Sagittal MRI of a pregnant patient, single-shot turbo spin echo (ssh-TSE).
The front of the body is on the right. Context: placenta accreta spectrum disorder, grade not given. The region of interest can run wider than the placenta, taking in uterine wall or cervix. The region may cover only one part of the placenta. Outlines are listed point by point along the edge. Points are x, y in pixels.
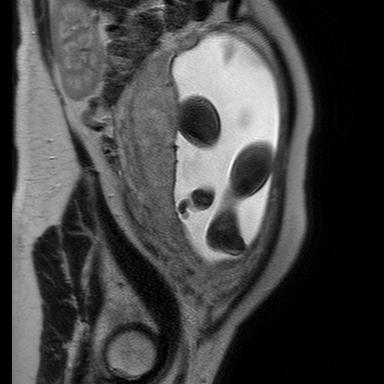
Region of interest for placenta accreta: outline 201,33 161,39 111,113 122,178 138,230 189,296 217,308 235,293 247,261 216,266 196,258 180,233 171,191 178,104 169,63 176,51.
From top to bottom the region covers roughly 70% of the picture.